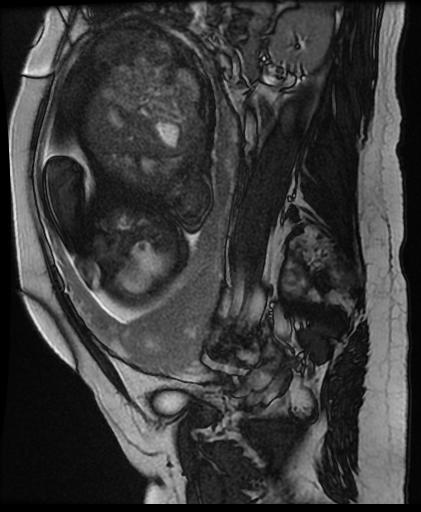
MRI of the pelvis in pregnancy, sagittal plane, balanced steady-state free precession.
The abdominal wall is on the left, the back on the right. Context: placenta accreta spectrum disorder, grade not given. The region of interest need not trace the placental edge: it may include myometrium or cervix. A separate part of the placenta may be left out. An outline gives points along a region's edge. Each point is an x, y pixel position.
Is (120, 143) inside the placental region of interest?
No.
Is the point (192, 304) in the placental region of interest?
Yes.
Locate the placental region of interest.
Placental region of interest: outline 223,103 238,124 240,166 232,191 220,298 200,365 191,377 178,380 143,373 94,339 66,290 50,222 59,248 107,312 121,322 163,305 214,203 215,116.